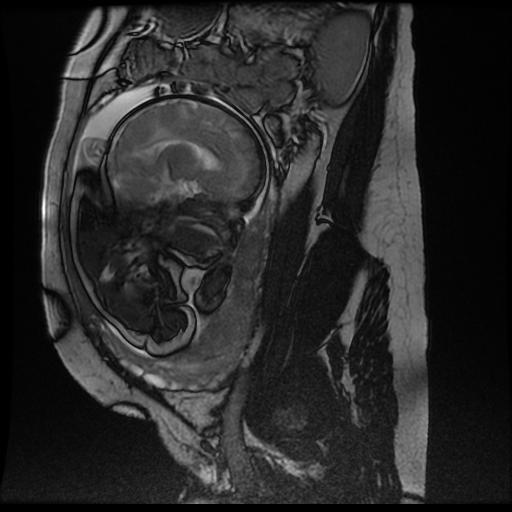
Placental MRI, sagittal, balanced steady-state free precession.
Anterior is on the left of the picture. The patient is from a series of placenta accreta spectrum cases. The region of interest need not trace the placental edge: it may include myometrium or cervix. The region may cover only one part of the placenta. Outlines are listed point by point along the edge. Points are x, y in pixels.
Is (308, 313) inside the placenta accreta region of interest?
No, it is outside.
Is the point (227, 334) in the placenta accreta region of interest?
Yes, it is inside.
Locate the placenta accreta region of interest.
Placenta accreta region of interest: outline 269,197 276,213 261,283 260,320 221,388 165,391 121,365 103,337 104,325 120,343 148,358 171,358 197,339 201,326 227,296 241,237.